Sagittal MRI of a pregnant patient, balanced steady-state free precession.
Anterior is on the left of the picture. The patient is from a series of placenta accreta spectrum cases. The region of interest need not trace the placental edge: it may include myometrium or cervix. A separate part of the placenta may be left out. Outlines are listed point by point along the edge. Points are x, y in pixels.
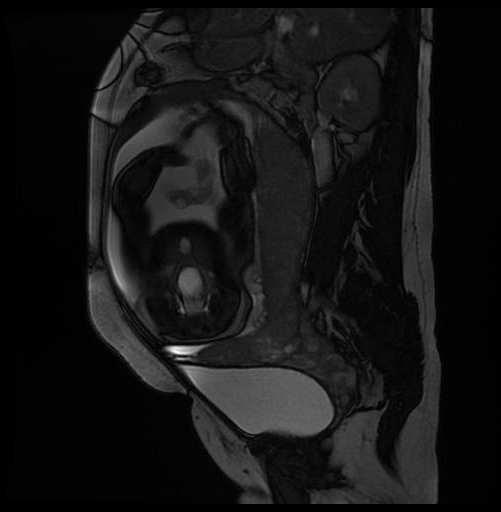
The placenta accreta region of interest is at most about 20% as thick as it is long.
Placenta accreta region of interest: outline 263,110 284,126 309,163 312,197 301,301 312,327 343,354 352,375 357,387 340,393 315,378 277,365 211,366 193,360 200,348 230,342 252,330 269,305 259,222.